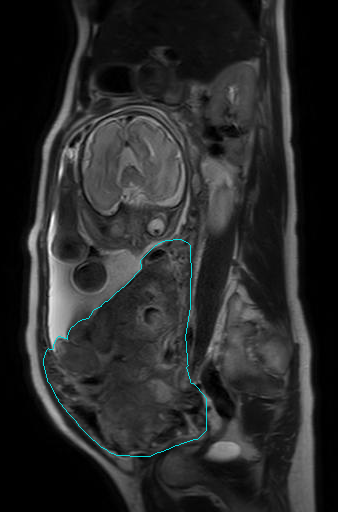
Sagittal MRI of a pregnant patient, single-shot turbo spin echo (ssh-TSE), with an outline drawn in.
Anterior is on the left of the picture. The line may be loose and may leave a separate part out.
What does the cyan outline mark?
The placenta accreta region of interest. It fills about 12% of the picture.